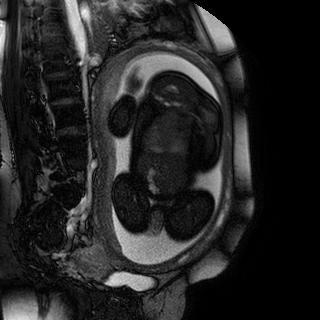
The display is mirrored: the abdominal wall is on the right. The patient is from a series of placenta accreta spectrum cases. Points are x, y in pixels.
Placental MRI, sagittal, balanced steady-state free precession.
Position of the maternal bowel: (96, 18).
Position of the maternal vertebral body: (46, 32).
Position of the fetal trunk: (148, 111) and (170, 166).
Position of the fetal limb: (199, 156) and (182, 197).
Position of the amniotic fluid: (157, 241).
Position of the cervix: (99, 266).